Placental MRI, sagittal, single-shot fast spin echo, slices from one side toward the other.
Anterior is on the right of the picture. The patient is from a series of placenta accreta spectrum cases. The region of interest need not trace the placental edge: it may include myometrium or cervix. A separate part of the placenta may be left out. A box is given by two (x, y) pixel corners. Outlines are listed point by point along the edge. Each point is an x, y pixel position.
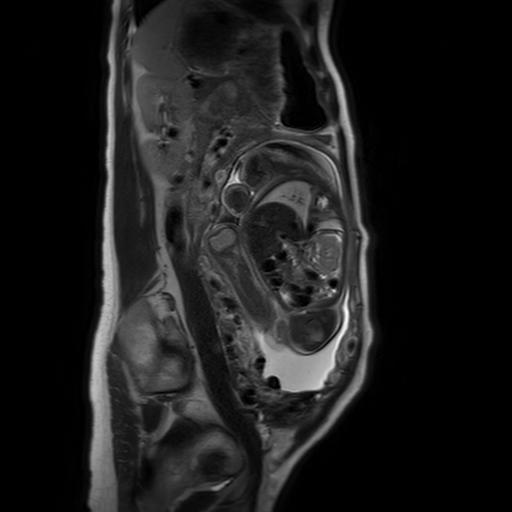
Image 1: placenta accreta region of interest, outline (208, 274) (205, 282) (226, 352) (234, 390) (266, 424) (291, 426) (315, 419) (329, 392) (285, 391) (280, 388) (277, 378) (263, 377) (252, 340) (233, 299).
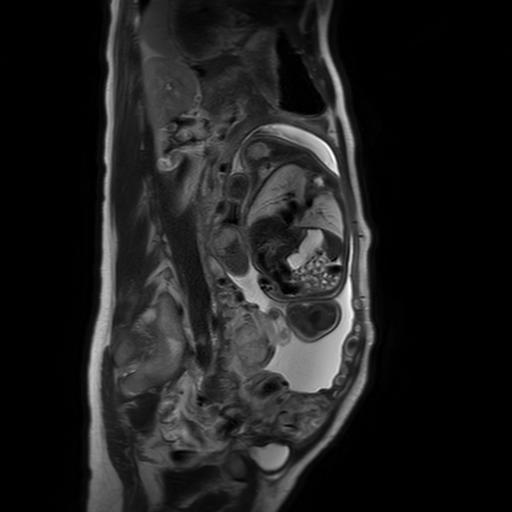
Image 2: region of interest, outline (226, 277) (214, 282) (217, 368) (182, 378) (191, 431) (218, 449) (299, 443) (322, 427) (347, 379) (322, 395) (293, 394) (289, 382) (264, 370) (274, 315) (252, 305).
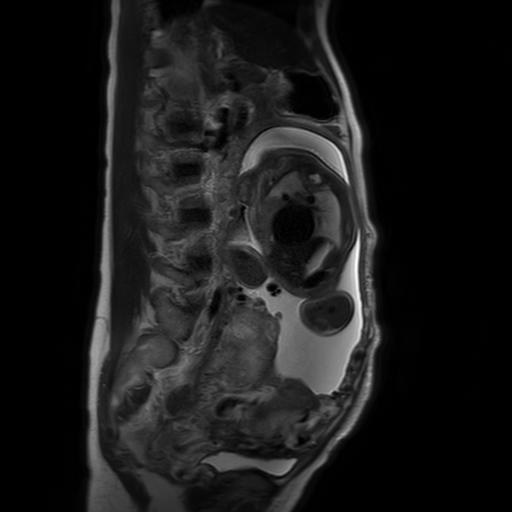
Image 3: region of interest, outline (231, 294) (207, 344) (190, 411) (166, 422) (161, 432) (162, 453) (178, 468) (197, 465) (215, 450) (279, 457) (314, 448) (349, 400) (350, 388) (314, 396) (303, 382) (282, 377) (272, 361) (274, 321) (259, 305).
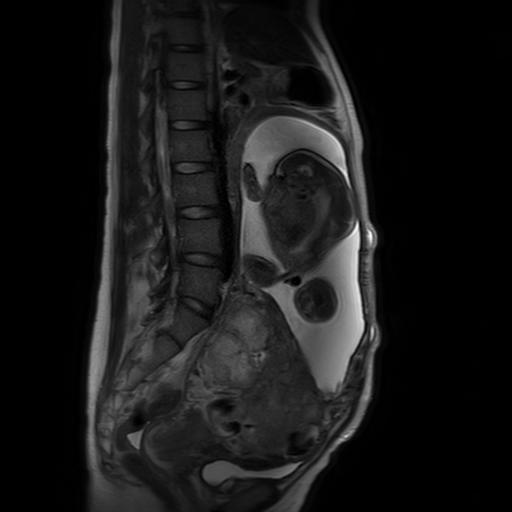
Image 4: region of interest, outline (235, 281) (197, 357) (182, 406) (147, 434) (146, 450) (162, 470) (181, 473) (213, 461) (262, 468) (301, 458) (326, 437) (356, 392) (358, 379) (323, 399) (276, 303).
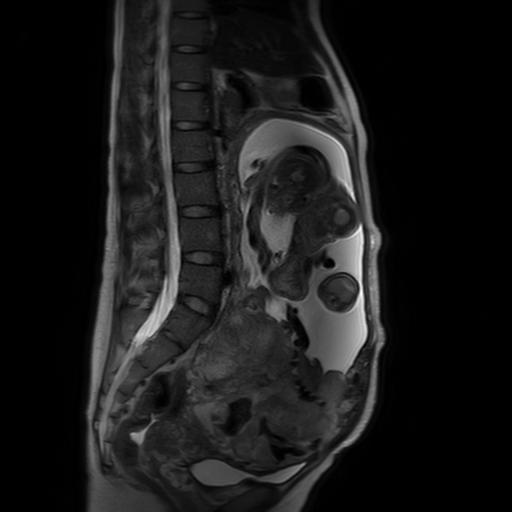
Image 5: region of interest, outline (234, 285) (218, 329) (192, 367) (182, 410) (146, 437) (155, 475) (205, 458) (224, 457) (250, 470) (304, 461) (331, 444) (356, 413) (358, 369) (321, 376) (318, 359) (301, 350) (262, 299).
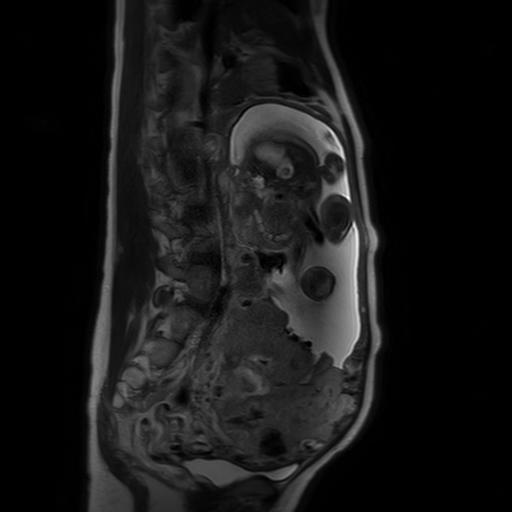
Image 6: region of interest, outline (242, 243) (226, 246) (228, 295) (203, 336) (182, 398) (162, 405) (149, 423) (145, 439) (155, 456) (221, 458) (269, 470) (308, 459) (352, 422) (361, 348) (353, 348) (343, 368) (323, 353) (313, 361) (291, 338) (288, 318) (269, 299).
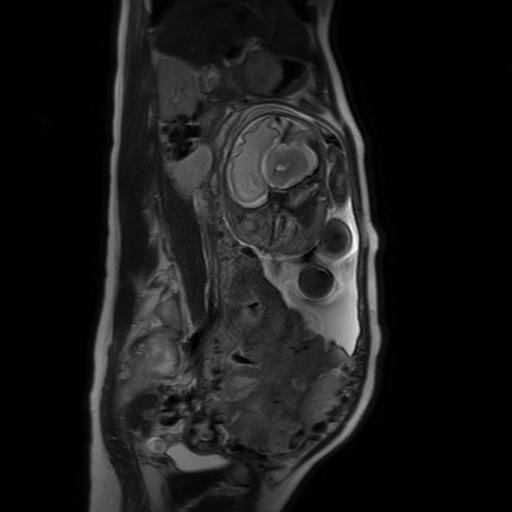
Image 7: region of interest, outline (227, 237) (213, 243) (218, 306) (201, 371) (179, 394) (181, 427) (198, 453) (282, 461) (341, 423) (359, 393) (362, 358) (358, 348) (346, 354) (340, 346) (330, 349) (322, 334) (306, 335) (299, 315) (262, 276) (252, 250).
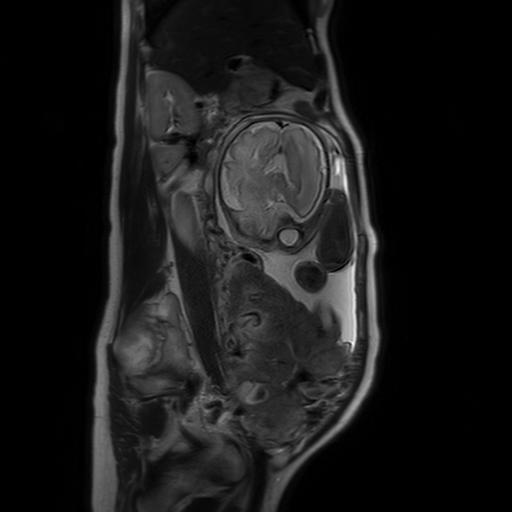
Image 8: region of interest, outline (218, 239) (211, 245) (210, 270) (226, 395) (259, 445) (273, 456) (297, 455) (330, 419) (362, 362) (340, 340) (329, 302) (310, 312) (265, 273) (261, 256).
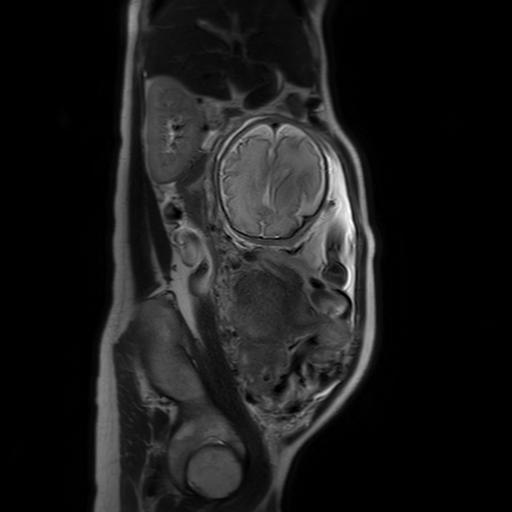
Image 9: region of interest, box (214, 237)-(357, 429).
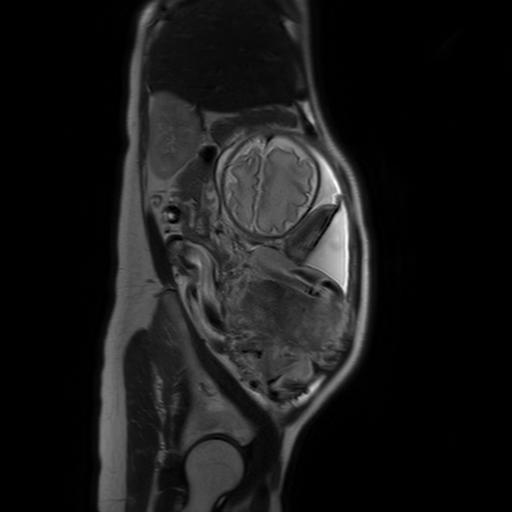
Image 10: region of interest, box (213, 220)-(351, 400).
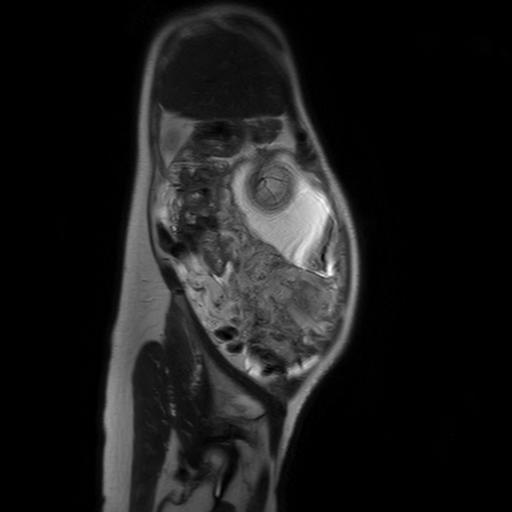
Image 11: region of interest, outline (222, 181) (221, 229) (243, 327) (254, 344) (285, 364) (320, 352) (337, 330) (346, 298) (332, 279) (291, 266) (274, 248) (258, 245).